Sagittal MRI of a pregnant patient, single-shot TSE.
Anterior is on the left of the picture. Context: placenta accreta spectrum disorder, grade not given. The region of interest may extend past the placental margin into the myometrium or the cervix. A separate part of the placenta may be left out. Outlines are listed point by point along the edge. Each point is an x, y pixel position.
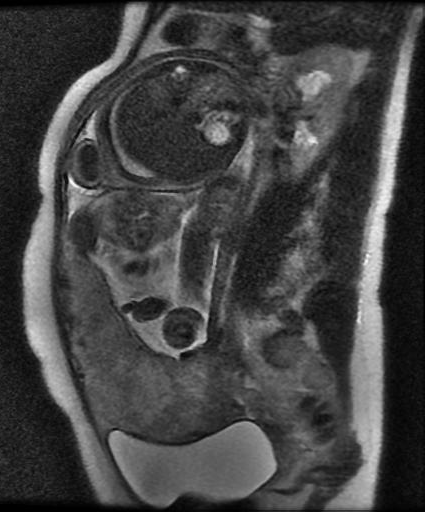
The region of interest for placenta accreta spans about 40% of the picture's height. At its thickest the region measures about 35% of its long extent.
Region of interest for placenta accreta: outline 66,244 103,273 111,302 147,349 181,360 210,346 266,407 257,417 176,444 105,423 80,393 58,314 55,266.